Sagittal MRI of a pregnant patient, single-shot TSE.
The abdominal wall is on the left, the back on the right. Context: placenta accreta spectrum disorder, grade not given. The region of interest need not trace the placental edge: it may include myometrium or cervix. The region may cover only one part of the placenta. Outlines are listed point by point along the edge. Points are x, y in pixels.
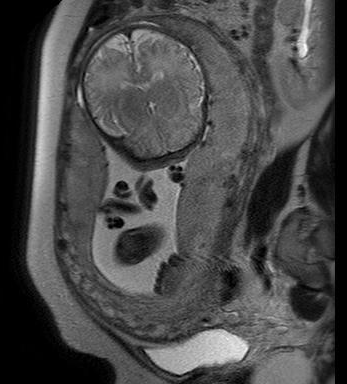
Placenta accreta region of interest: outline 160,15 175,15 216,30 234,46 252,70 261,110 257,155 219,277 216,325 204,329 173,324 188,282 177,225 190,158 209,132 214,90 201,55 154,19.
The region spans about 80% of the picture's height. At its thickest the region measures about 20% of its long extent.